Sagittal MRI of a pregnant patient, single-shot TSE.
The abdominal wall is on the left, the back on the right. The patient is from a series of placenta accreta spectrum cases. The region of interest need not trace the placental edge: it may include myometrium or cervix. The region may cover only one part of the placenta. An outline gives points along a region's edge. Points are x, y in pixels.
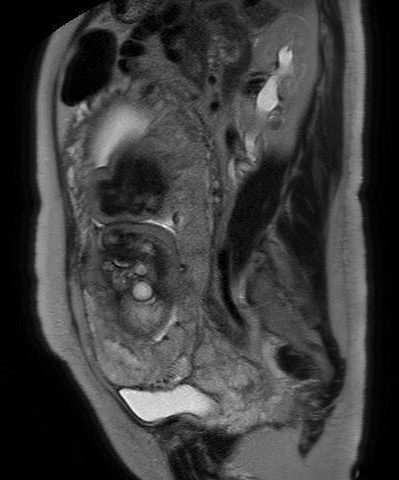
Measurements: From top to bottom the placenta accreta region of interest covers roughly 60% of the picture.
Placenta accreta region of interest: outline 175,105 186,105 209,131 219,166 220,216 208,254 207,301 215,325 243,356 242,376 224,391 203,393 182,382 168,393 150,393 104,377 93,358 81,289 77,252 80,226 87,221 94,230 80,266 87,294 113,328 136,341 156,341 174,324 181,269 174,183 169,160 149,129 157,108.